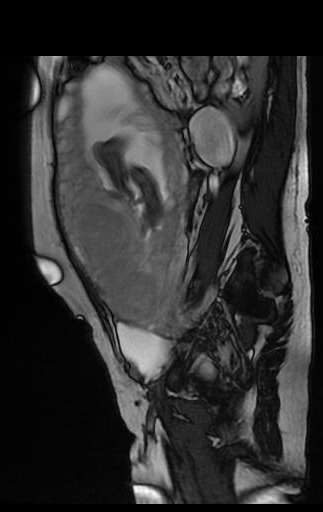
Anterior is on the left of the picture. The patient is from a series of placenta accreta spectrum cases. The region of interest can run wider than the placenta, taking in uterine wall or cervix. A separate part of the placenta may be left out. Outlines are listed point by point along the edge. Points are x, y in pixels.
Sagittal MRI of a pregnant patient, balanced SSFP.
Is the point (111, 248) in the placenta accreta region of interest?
Yes.
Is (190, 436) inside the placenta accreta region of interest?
No, it is outside.
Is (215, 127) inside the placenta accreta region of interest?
No, it is outside.
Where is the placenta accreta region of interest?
Placenta accreta region of interest: outline 159,106 179,140 185,179 186,236 179,295 189,323 175,337 133,328 112,312 67,238 59,198 60,128 79,112 83,151 96,179 124,205 142,240 152,243 162,224 168,190 156,129 155,110.